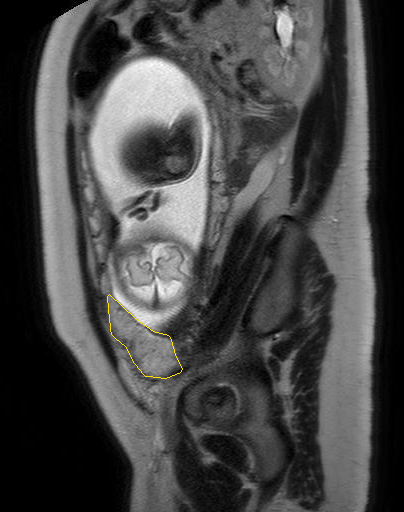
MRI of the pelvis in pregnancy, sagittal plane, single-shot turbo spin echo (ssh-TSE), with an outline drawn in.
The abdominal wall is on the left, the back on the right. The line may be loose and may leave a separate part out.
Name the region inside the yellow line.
The region of interest for placenta accreta. It spans about 15% of the picture's height. It is at most about 40% as thick as it is long.